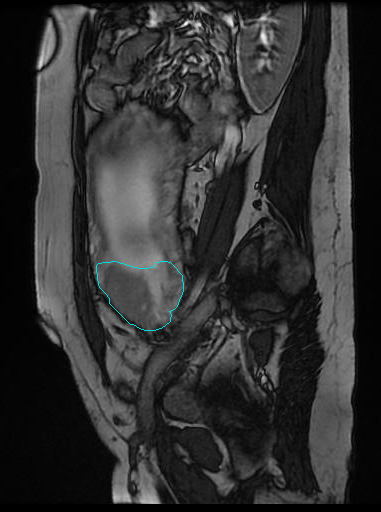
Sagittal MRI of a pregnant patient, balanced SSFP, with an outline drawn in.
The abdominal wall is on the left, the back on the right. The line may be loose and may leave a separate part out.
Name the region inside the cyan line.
The region of interest for placenta accreta. It fills about 2% of the picture.